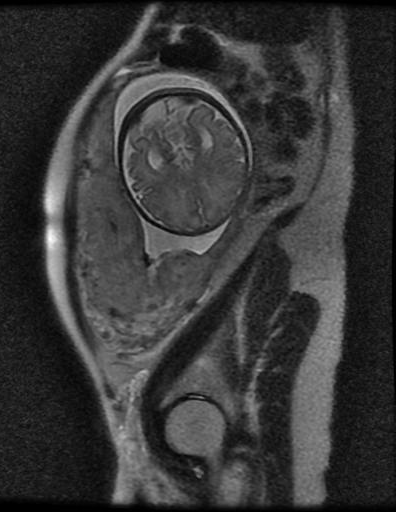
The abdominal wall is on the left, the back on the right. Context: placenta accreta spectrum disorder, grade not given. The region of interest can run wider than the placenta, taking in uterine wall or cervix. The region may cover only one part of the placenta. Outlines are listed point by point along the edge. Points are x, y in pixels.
Sagittal MRI of a pregnant patient, single-shot turbo spin echo (ssh-TSE).
- The placental region of interest is at most about 35% as thick as it is long.
- It spans about 50% of the picture's height.
Placental region of interest: outline 109,87 116,87 109,115 112,161 141,230 146,261 175,250 218,255 190,309 163,338 134,354 114,349 98,334 83,309 77,266 74,176 92,112.